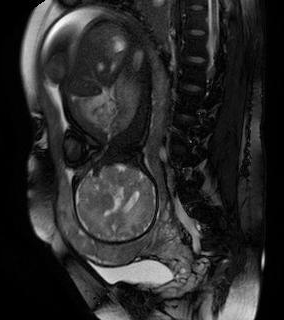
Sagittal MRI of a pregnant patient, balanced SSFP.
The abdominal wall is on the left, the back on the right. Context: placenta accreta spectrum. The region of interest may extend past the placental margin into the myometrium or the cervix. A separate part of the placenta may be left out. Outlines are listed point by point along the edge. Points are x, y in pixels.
Position of the placenta accreta region of interest: outline 154,51 164,66 166,81 166,116 160,158 166,173 167,195 178,224 179,242 190,250 190,258 187,264 178,269 158,259 135,259 115,266 103,266 79,251 59,226 56,201 62,168 75,223 88,237 103,244 124,246 137,243 152,231 160,212 159,188 146,158 153,107.
The region takes up about 7% of the picture's area.